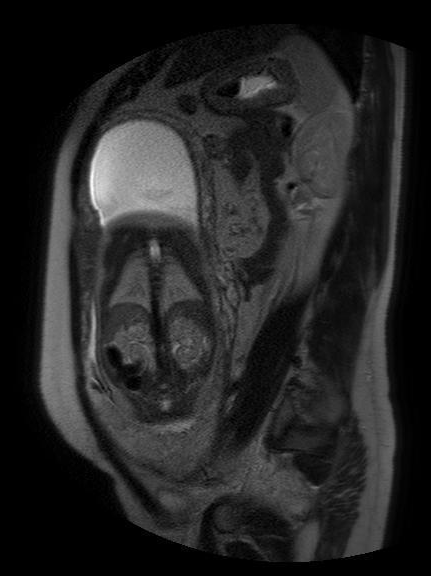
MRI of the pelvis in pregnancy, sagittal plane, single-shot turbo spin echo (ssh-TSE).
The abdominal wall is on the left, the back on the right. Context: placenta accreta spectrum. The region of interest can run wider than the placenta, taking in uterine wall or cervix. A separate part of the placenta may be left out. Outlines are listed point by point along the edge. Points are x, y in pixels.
Placenta accreta region of interest: outline 88,360 99,387 125,416 153,431 168,432 188,427 205,408 224,367 220,415 206,465 189,478 177,477 145,468 133,458 99,422 88,400 84,367.
The region fills about 2% of the picture.